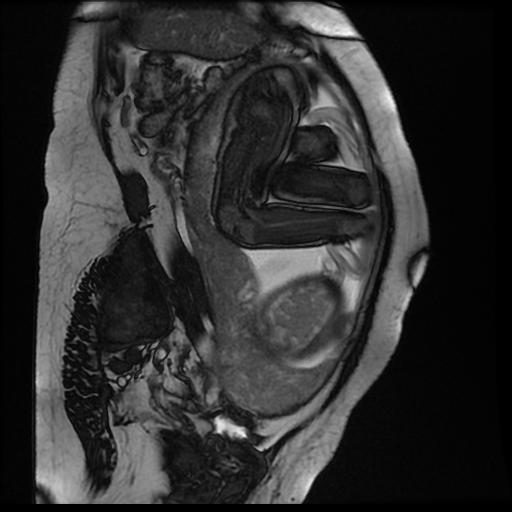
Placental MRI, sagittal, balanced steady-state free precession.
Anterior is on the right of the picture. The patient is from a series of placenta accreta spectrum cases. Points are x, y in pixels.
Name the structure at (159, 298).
Hip bone.
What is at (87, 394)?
Gluteal muscle.
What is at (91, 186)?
Subcutaneous fat.
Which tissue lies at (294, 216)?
Fetal limb.